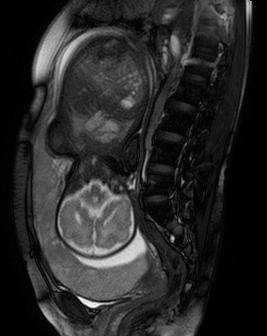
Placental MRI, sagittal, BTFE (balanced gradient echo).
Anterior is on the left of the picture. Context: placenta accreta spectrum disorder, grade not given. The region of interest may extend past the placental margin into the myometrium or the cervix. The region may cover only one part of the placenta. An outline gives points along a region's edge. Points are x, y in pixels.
From top to bottom the placental region of interest covers roughly 55% of the picture. It fills about 8% of the picture.
{"placental region of interest": "outline 46,110 41,134 57,175 58,197 54,224 66,251 71,257 100,271 125,264 144,252 150,243 164,270 162,288 110,302 93,302 67,290 51,276 43,262 34,230 30,165 33,138"}